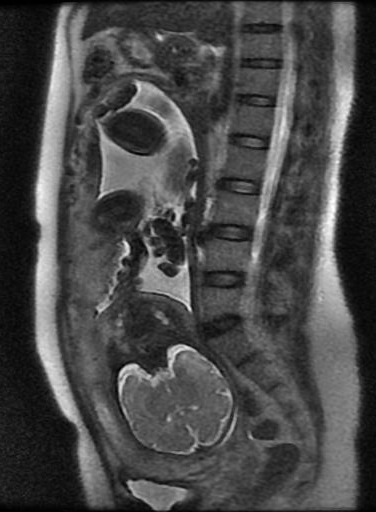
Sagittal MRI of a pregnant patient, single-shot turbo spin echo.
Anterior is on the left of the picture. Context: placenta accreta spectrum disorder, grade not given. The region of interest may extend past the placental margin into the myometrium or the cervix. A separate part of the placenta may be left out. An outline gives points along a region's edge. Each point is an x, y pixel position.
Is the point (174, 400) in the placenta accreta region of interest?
No.
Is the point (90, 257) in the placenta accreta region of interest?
Yes, it is inside.
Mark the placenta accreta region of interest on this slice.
Placenta accreta region of interest: outline (85, 120) (95, 130) (97, 150) (97, 178) (89, 204) (91, 222) (109, 238) (112, 247) (111, 271) (95, 312) (94, 357) (99, 380) (119, 431) (131, 448) (157, 459) (195, 465) (216, 460) (238, 441) (220, 474) (206, 480) (152, 481) (116, 460) (77, 369) (67, 306) (68, 178) (72, 143) (79, 121).